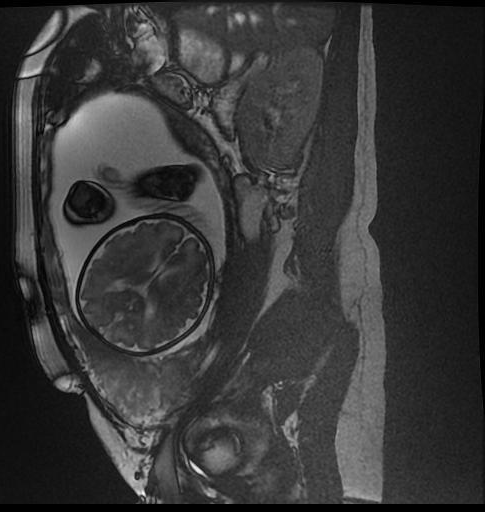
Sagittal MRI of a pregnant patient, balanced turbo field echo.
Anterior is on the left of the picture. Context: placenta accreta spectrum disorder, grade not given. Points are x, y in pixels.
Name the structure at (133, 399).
Placenta.
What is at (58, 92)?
Maternal bowel.
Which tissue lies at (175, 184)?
Fetal limb.
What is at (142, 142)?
Amniotic fluid.
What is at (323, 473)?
Gluteal muscle.